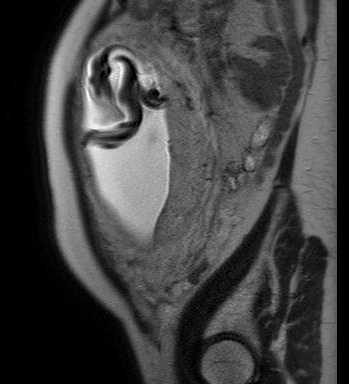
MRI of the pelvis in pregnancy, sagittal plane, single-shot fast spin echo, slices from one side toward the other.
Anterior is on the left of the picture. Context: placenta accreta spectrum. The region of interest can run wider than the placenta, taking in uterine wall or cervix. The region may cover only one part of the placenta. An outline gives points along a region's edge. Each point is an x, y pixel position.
Image 1: region of interest for placenta accreta, outline 160,47 191,63 212,121 217,167 212,212 201,253 174,285 156,293 153,288 156,267 154,229 171,187 171,138.
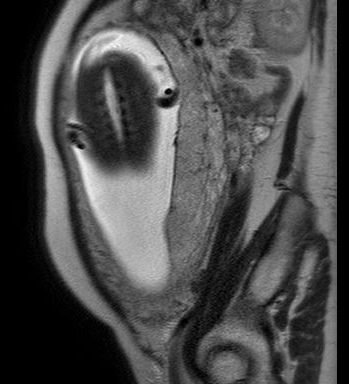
Image 2: region of interest, outline 165,36 175,37 189,47 208,74 217,103 227,168 223,203 208,257 188,305 176,308 173,294 175,274 166,226 173,205 176,141 183,95 169,59 154,40.
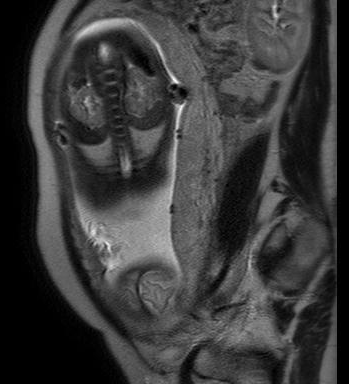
Image 3: region of interest, outline 139,12 166,18 189,39 206,68 215,107 219,146 216,192 206,237 203,272 195,302 187,311 176,303 187,277 174,239 172,211 179,142 191,94 190,88 177,76 160,40.
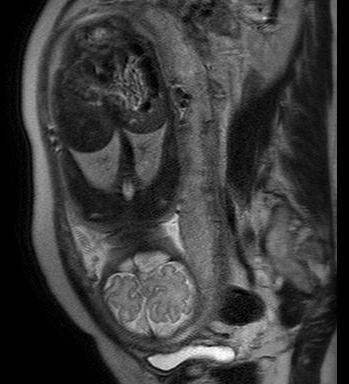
Image 4: region of interest, outline 172,37 193,48 201,61 207,73 214,116 224,282 204,326 197,325 205,309 206,295 179,226 187,166 185,113 194,95 184,90 166,67 164,46.
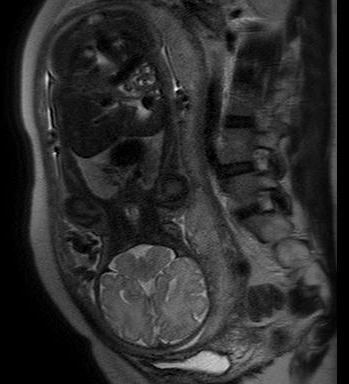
Image 5: region of interest, outline 169,3 178,3 193,24 204,61 207,79 200,139 207,173 248,274 231,324 259,330 261,339 242,355 197,348 214,310 214,288 188,235 189,210 197,192 186,169 184,124 191,99 167,54 162,10.
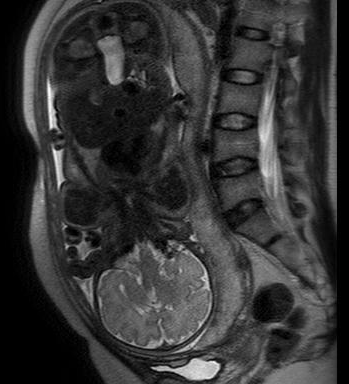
Image 6: region of interest, outline 168,8 176,8 199,31 208,63 196,154 215,219 240,244 247,258 253,281 244,311 244,324 258,329 263,338 264,351 258,367 230,364 219,355 191,352 213,321 217,294 214,271 193,218 198,194 184,147 192,103 174,73 171,28 163,11.
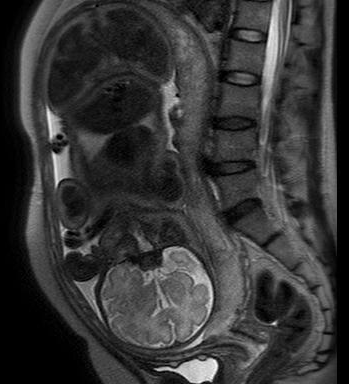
Image 7: region of interest, outline 158,2 167,2 195,28 208,53 210,94 199,177 242,248 249,282 246,316 274,330 263,359 242,371 204,351 218,312 218,281 189,208 186,165 176,141 183,109 181,63 168,26 147,4.
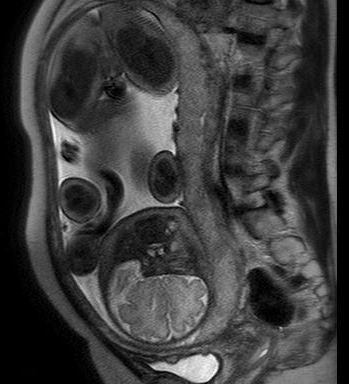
Image 8: region of interest, outline 165,8 181,14 200,34 221,85 211,172 213,193 241,250 243,275 235,313 248,315 275,335 272,354 256,366 235,367 224,351 189,344 216,293 209,254 184,192 176,140 181,56 165,22.
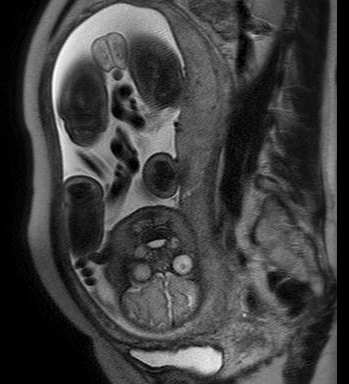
Image 9: region of interest, outline 158,4 184,11 221,52 229,73 233,96 214,171 215,219 220,242 245,282 240,312 263,324 270,344 259,359 188,341 187,332 207,305 208,281 182,200 178,160 177,135 190,90 187,67.
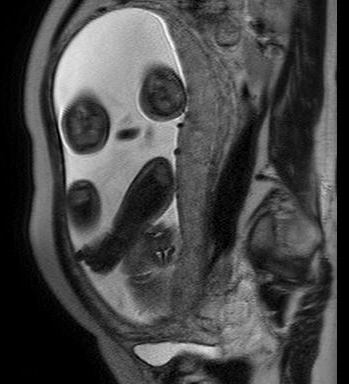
Image 10: region of interest, outline 165,8 171,9 195,29 218,54 231,80 234,106 229,139 218,167 208,210 208,294 213,303 206,321 195,332 170,332 174,283 185,237 179,209 176,153 188,112 189,90 182,61 165,21.
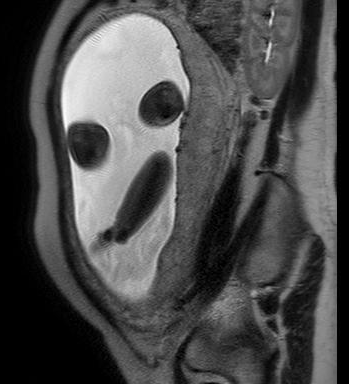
Image 11: region of interest, outline 163,10 189,25 230,71 238,114 228,161 207,212 187,285 172,312 151,321 135,313 151,302 160,258 175,226 179,147 193,95 180,43.
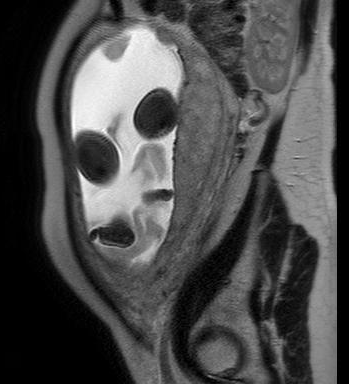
Image 12: region of interest, outline 176,21 235,96 237,128 217,202 189,268 168,297 148,310 131,308 96,279 94,250 134,271 150,266 167,237 176,198 174,139 187,77.